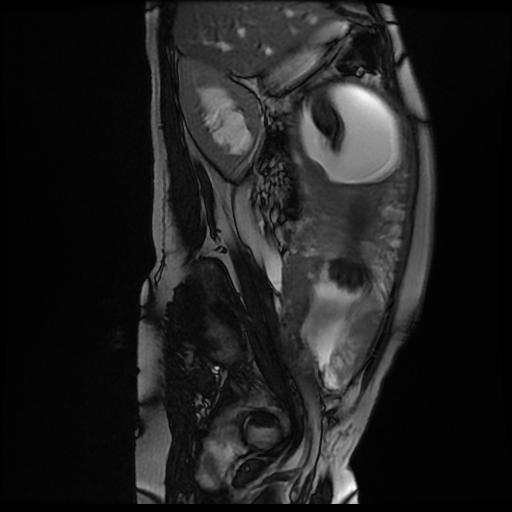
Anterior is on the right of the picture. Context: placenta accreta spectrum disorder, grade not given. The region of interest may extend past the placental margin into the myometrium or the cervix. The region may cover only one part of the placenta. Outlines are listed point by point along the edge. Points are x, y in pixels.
Sagittal MRI of a pregnant patient, balanced SSFP.
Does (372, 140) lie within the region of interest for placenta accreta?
No, it lies outside the region.
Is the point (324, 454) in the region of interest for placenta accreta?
No, it is outside.
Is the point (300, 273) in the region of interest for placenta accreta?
Yes.
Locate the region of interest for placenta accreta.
Region of interest for placenta accreta: outline 318,254 302,256 286,263 280,317 288,336 309,354 322,371 327,384 333,386 343,383 355,369 381,310 375,292 364,293 353,303 334,336 332,354 322,368 307,348 301,330 323,263.